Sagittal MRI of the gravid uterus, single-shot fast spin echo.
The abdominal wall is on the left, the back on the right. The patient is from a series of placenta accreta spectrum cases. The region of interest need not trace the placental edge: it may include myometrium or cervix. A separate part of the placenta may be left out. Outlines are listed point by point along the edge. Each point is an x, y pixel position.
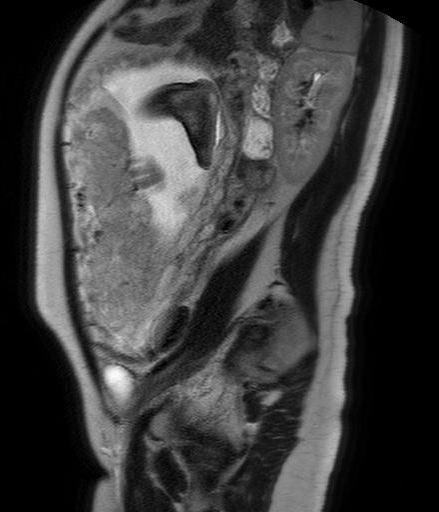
- From top to bottom the placenta accreta region of interest covers roughly 55% of the picture.
Position of the placenta accreta region of interest: outline 98,86 122,123 125,163 153,233 175,237 217,169 221,180 206,256 174,305 158,348 145,360 100,350 84,331 75,290 62,126.